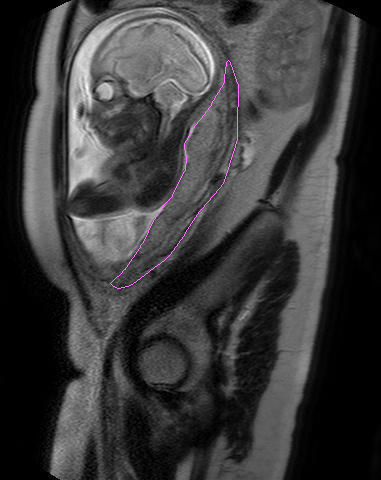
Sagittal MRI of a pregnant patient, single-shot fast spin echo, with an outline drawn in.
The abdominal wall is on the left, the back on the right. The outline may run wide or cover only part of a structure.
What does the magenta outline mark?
The placental region of interest. It is at most about 20% as thick as it is long. It fills about 4% of the picture.